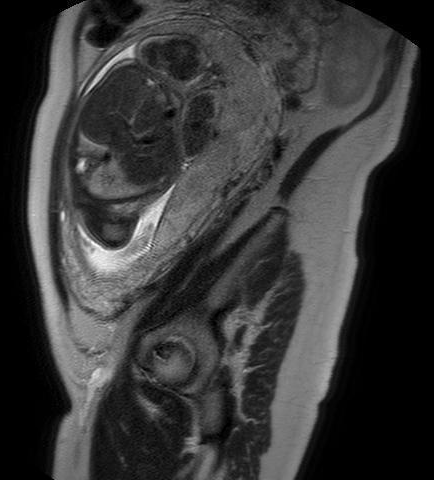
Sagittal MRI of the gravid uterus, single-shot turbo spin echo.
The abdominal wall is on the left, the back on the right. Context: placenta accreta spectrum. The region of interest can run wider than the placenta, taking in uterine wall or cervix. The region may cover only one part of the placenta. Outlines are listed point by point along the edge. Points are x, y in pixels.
Placenta accreta region of interest: outline (169, 14) (209, 16) (242, 35) (281, 83) (282, 109) (271, 144) (231, 204) (163, 275) (144, 284) (173, 191) (214, 145) (225, 110) (226, 89) (208, 45) (177, 32) (152, 32).
The region fills about 7% of the picture.